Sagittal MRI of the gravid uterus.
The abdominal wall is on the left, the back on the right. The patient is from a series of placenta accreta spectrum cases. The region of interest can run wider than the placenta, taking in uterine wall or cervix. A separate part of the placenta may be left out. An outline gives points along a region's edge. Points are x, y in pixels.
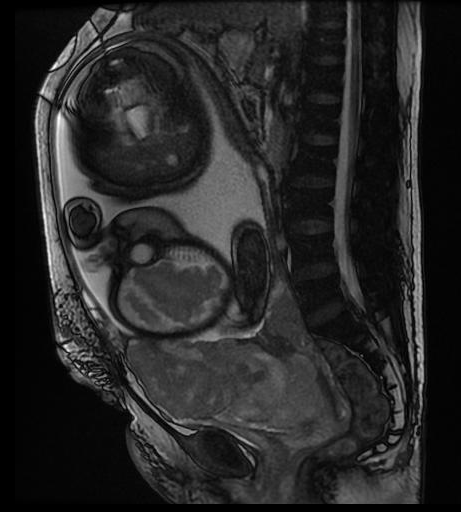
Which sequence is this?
Balanced SSFP.
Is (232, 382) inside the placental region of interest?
Yes, it is inside.
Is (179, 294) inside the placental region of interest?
No, it is outside.
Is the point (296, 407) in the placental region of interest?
Yes.
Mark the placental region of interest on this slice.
Placental region of interest: outline 287,292 347,399 350,424 342,435 296,467 277,468 227,432 182,426 150,404 123,353 125,335 180,344 244,341 256,336.